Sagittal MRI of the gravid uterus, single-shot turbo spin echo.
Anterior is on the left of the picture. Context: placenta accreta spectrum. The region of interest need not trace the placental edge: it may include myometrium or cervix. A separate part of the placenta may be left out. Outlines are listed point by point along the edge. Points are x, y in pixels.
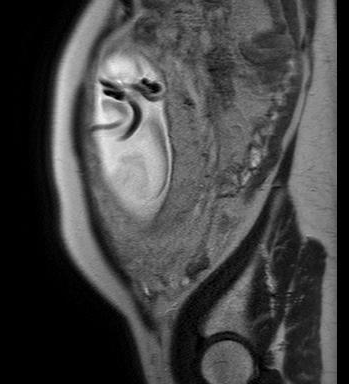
Placenta accreta region of interest: outline 145,40 167,48 194,69 208,95 216,148 202,247 176,289 164,289 149,272 152,229 174,173 174,145 167,128 166,73 142,50.
- The region fills about 8% of the picture.
- At its thickest the region measures about 20% of its long extent.